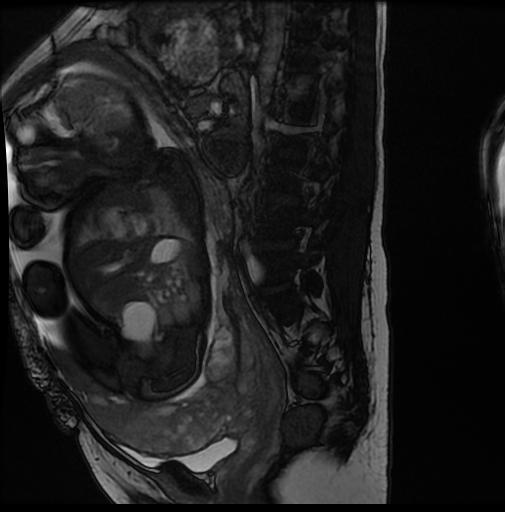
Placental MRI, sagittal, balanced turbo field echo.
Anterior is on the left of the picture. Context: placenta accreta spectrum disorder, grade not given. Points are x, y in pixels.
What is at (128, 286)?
Fetal trunk.
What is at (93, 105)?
Fetal brain.
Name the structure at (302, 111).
Maternal vertebral body.
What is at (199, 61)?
Maternal bowel.